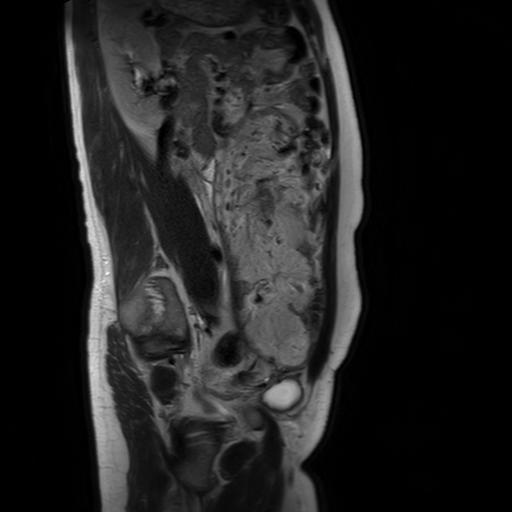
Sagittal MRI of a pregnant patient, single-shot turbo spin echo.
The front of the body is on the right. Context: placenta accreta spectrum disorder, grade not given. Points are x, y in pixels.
Maternal bowel: (244, 43).
Paraspinal muscle: (91, 63) and (109, 164).
Iliopsoas muscle: (170, 199) and (198, 258).
Placenta: (274, 318).
Maternal bladder: (282, 395).
Gluteal muscle: (155, 467).
Hip or thigh muscle: (249, 471).